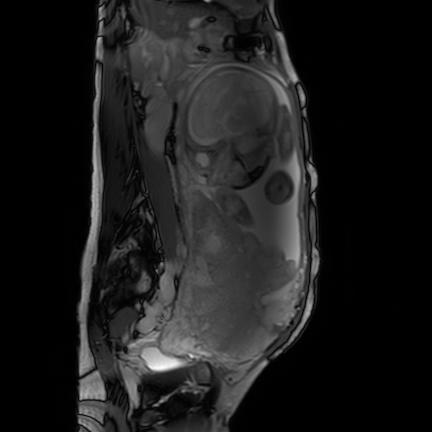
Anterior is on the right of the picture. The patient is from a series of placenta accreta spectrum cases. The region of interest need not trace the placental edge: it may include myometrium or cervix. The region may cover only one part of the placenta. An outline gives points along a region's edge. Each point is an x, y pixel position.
Placental MRI, sagittal.
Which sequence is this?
Balanced steady-state free precession.
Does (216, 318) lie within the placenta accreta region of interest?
Yes.
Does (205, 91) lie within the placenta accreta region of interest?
No.
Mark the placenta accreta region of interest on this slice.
Placenta accreta region of interest: outline 178,177 187,256 176,302 161,328 160,347 224,373 237,370 268,347 298,312 305,266 295,268 276,247 264,253 256,238 241,234.